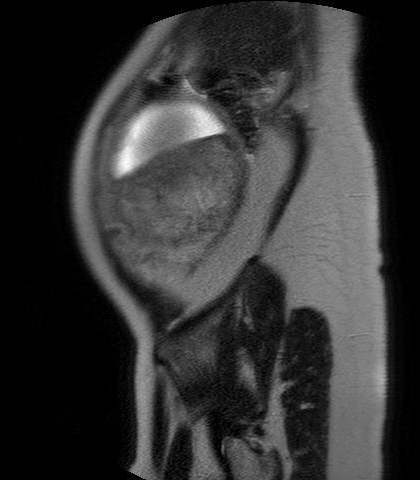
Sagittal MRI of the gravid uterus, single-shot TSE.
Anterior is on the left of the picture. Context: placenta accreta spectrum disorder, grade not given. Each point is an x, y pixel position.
Placenta: (166, 173).
Subcutaneous fat: (323, 193) and (310, 240).
Gluteal muscle: (305, 337).
Hip or thigh muscle: (184, 365) and (225, 403).